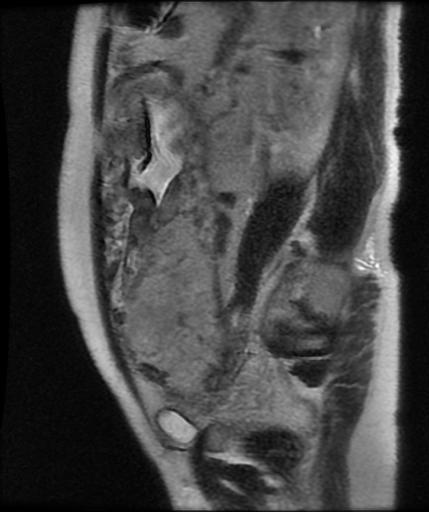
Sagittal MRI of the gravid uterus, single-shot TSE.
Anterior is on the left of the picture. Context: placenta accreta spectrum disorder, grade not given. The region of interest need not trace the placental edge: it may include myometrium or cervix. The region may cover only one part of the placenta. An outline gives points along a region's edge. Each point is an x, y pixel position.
Position of the region of interest for placenta accreta: outline 199,142 227,350 225,376 211,396 183,398 141,369 121,340 113,306 139,269 165,192.
The region spans about 50% of the picture's height.